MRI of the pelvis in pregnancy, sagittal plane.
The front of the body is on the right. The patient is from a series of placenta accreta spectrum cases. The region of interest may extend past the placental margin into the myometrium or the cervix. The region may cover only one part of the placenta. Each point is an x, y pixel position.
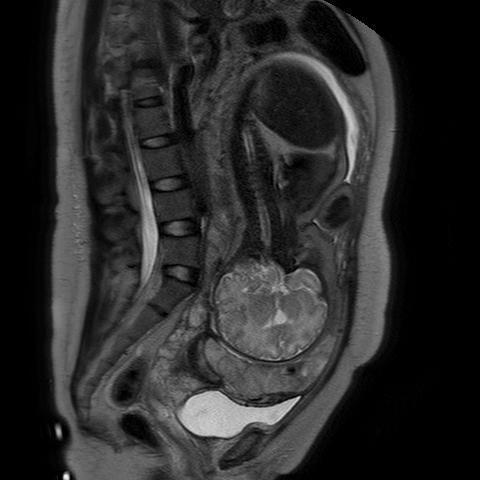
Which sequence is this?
Single-shot turbo spin echo.
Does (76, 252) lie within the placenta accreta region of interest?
No, it lies outside the region.
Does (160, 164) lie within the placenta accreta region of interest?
No, it lies outside the region.